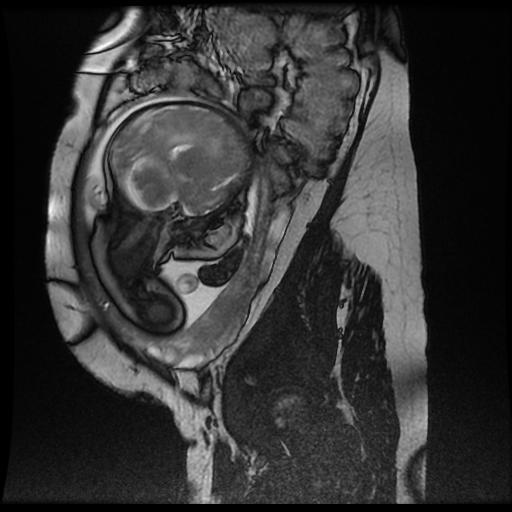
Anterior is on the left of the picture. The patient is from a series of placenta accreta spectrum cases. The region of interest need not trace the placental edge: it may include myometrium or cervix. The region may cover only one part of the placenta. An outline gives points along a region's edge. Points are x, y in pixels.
Sagittal MRI of the gravid uterus, balanced SSFP.
The placenta accreta region of interest spans about 30% of the picture's height. It takes up about 2% of the picture's area.
Placenta accreta region of interest: outline 268,221 259,276 247,313 237,336 215,357 193,370 171,369 130,347 112,329 104,295 118,316 135,330 172,336 187,329 233,278 258,229.